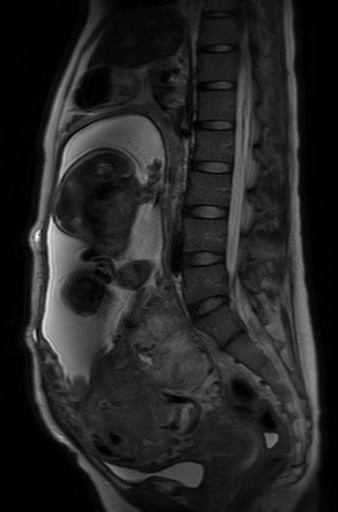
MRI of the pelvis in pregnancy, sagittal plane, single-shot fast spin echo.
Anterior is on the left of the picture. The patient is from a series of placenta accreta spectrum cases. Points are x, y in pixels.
Position of the maternal bowel: (158, 80) and (99, 92).
Position of the amniotic fluid: (125, 133) and (60, 250).
Position of the fetal trunk: (97, 191).
Position of the placenta: (111, 446).